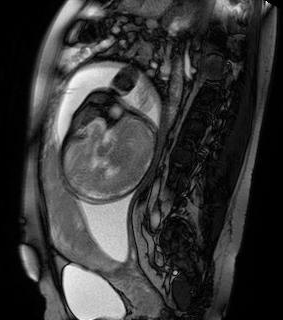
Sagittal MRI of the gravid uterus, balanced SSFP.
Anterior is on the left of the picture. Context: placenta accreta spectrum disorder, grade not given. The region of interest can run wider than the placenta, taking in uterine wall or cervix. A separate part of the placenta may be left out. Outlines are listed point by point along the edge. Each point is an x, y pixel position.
Region of interest for placenta accreta: outline 53,135 57,176 77,204 91,240 107,256 122,263 129,256 133,239 138,264 159,295 158,305 140,307 130,302 101,274 64,258 52,243 41,173 42,153.
Measurements: The region is at most about 20% as thick as it is long. It fills about 6% of the picture.